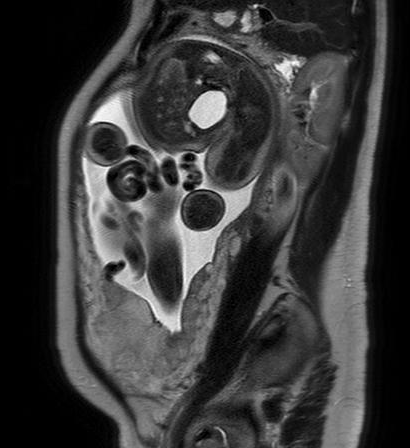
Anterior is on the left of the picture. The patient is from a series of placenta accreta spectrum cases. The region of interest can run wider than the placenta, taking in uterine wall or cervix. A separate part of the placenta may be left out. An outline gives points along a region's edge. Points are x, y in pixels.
Sagittal MRI of a pregnant patient, single-shot TSE.
Placental region of interest: outline (219, 262) (225, 263) (228, 278) (192, 380) (174, 395) (130, 391) (89, 349) (86, 323) (100, 288) (113, 283) (136, 295) (156, 325) (178, 337) (195, 277).
- The region takes up about 6% of the picture's area.